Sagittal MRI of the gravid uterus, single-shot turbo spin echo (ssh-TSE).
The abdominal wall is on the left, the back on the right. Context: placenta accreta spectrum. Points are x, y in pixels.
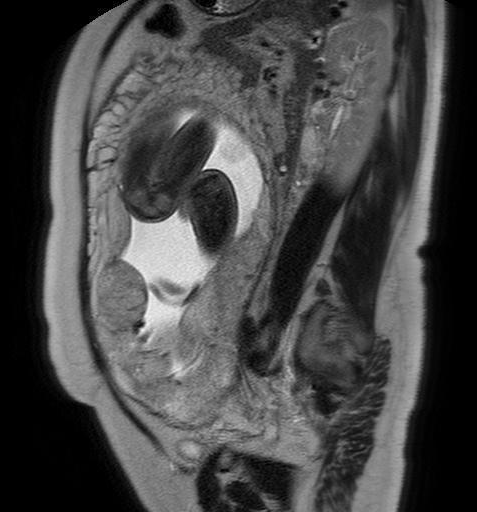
Position of the maternal bowel: (284, 37).
Position of the maternal kidney: (342, 150).
Position of the paraspinal muscle: (391, 162).
Position of the iliopsoas muscle: (322, 202).
Position of the fetal limb: (213, 207).
Position of the amniotic fluid: (168, 252).
Position of the myometrium: (225, 280).
Position of the subcutaneous fat: (397, 322).